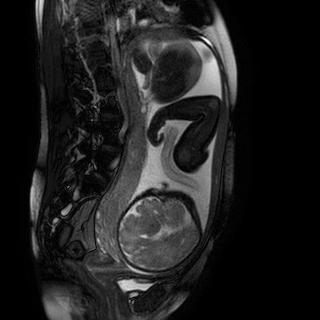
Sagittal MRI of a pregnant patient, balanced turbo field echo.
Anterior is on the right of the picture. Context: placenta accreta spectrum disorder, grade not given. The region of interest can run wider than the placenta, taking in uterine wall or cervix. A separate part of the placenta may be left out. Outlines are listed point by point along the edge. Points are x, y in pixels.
Position of the placenta accreta region of interest: outline 169,26 137,31 126,43 122,61 122,80 129,111 128,131 116,173 93,214 96,248 86,254 83,263 84,269 91,278 100,284 104,284 118,275 137,275 124,266 114,241 119,213 139,177 144,158 143,121 138,92 130,66 130,52 134,45 140,41 198,39 191,30.
At its thickest the region measures about 15% of its long extent.